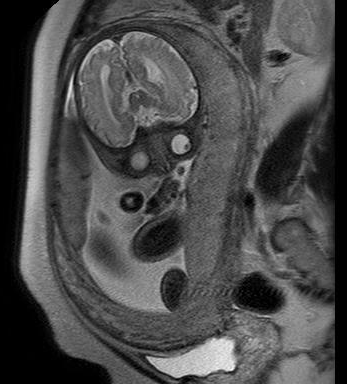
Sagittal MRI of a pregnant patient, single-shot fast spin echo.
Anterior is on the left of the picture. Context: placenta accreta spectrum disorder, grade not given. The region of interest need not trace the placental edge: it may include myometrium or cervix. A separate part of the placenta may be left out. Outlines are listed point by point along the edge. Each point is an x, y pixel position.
At its thickest the placenta accreta region of interest measures about 15% of its long extent. From top to bottom the region covers roughly 85% of the picture.
Placenta accreta region of interest: outline 159,17 200,23 221,40 257,89 257,129 237,207 237,252 222,329 207,337 196,319 187,269 190,176 204,144 208,90 194,54 151,23.